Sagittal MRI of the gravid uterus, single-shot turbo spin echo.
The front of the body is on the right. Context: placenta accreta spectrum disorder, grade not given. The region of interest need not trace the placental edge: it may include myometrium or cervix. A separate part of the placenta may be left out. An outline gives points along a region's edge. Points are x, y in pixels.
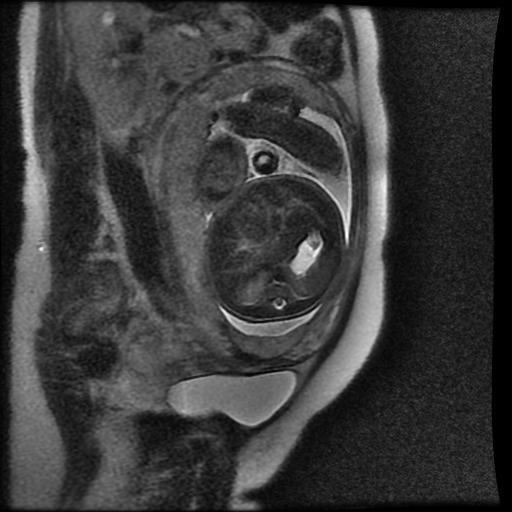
From top to bottom the region of interest for placenta accreta covers roughly 60% of the picture.
{"region of interest for placenta accreta": "outline 281,58 250,58 220,68 189,89 161,122 150,153 181,310 205,352 236,371 296,360 320,343 324,331 314,322 284,337 241,333 218,312 202,263 193,199 195,162 219,107 256,83 277,82 331,114 340,116 349,110 321,79"}